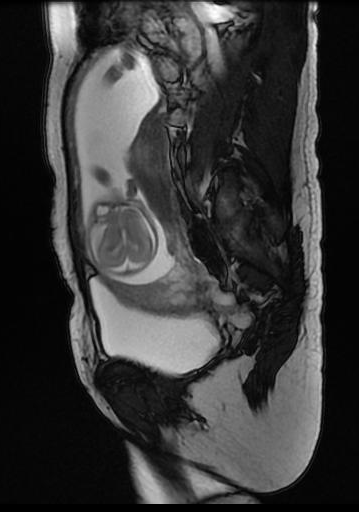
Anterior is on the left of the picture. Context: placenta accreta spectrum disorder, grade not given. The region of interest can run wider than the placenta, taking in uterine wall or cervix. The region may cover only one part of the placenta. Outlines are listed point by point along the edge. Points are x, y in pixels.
Placental MRI, sagittal, balanced SSFP, slices from one side toward the other.
Image 1: placental region of interest, outline 174,227 188,256 204,271 199,305 186,315 166,317 124,306 113,297 104,279 135,284 166,272 173,259.
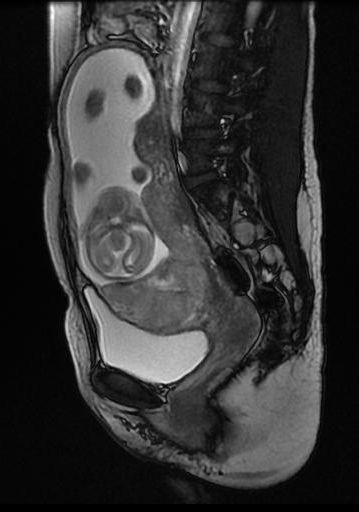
Image 2: region of interest, outline 150,181 172,182 192,206 216,266 251,305 256,335 250,340 213,343 202,331 147,332 120,319 103,300 97,284 137,282 169,252 140,201.
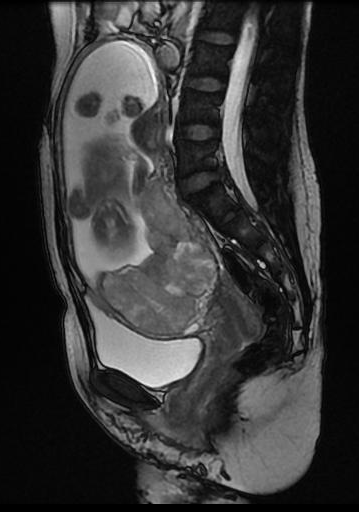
Image 3: region of interest, outline 161,176 174,181 178,202 204,222 224,279 241,291 258,319 258,337 240,351 208,353 192,336 147,337 103,313 88,296 87,285 96,284 98,275 136,266 153,253 137,200.
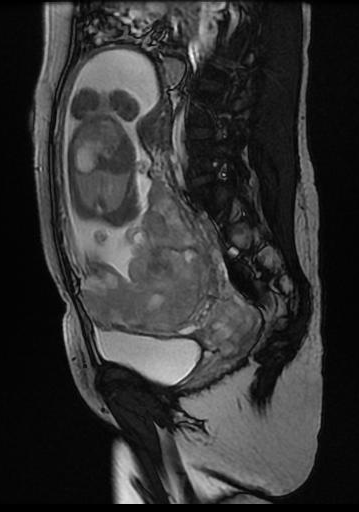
Image 4: region of interest, outline 163,153 183,199 210,218 234,286 263,318 254,341 233,359 222,361 188,339 101,329 77,292 79,277 95,259 136,284 129,269 135,253 130,230 148,217 149,170.
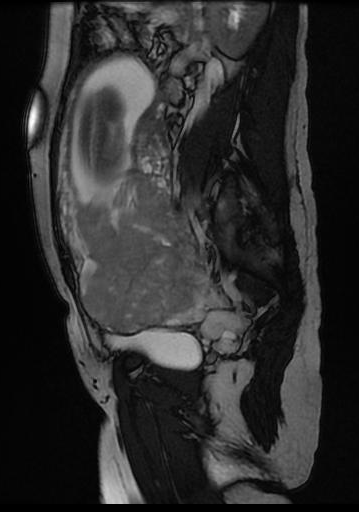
Image 5: region of interest, outline 136,169 184,218 197,266 240,315 236,324 213,335 195,326 123,335 89,317 58,208 64,196 98,207.
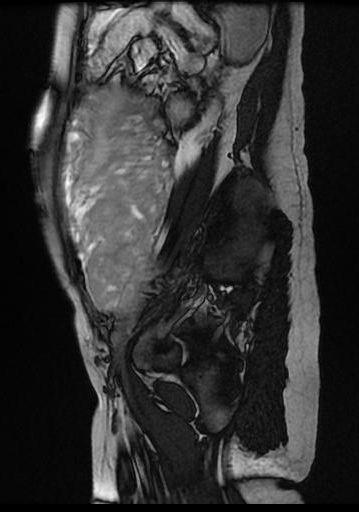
Image 6: region of interest, outline 115,89 152,103 164,122 171,185 152,235 141,300 114,312 94,303 69,230 63,180 66,132 90,93.